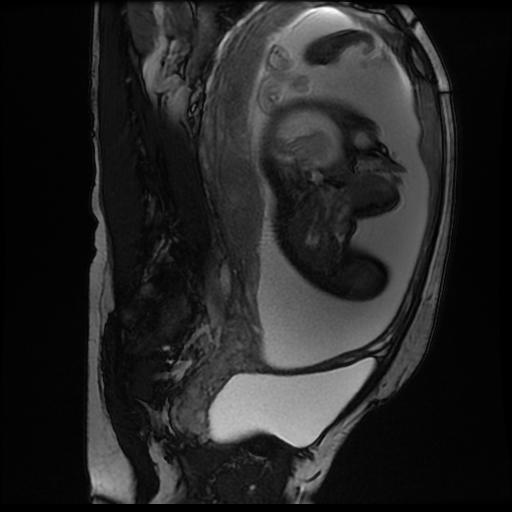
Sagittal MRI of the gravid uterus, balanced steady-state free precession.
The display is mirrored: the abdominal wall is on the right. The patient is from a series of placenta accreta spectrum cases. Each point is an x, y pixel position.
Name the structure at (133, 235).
Paraspinal muscle.
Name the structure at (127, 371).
Gluteal muscle.
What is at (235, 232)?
Placenta.
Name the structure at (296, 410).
Maternal bladder.
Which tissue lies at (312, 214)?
Fetal trunk.